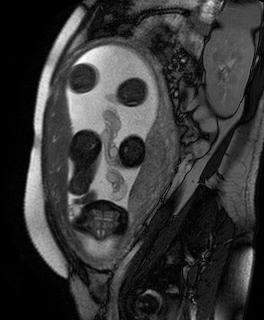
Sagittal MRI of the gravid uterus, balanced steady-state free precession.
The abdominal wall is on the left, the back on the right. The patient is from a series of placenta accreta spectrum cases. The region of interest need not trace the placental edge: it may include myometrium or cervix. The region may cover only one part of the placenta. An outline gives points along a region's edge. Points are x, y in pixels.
Region of interest for placenta accreta: outline 163,108 173,111 177,130 174,174 153,211 128,246 131,225 129,195 145,157 148,136.
From top to bottom the region covers roughly 45% of the picture. It fills about 4% of the picture.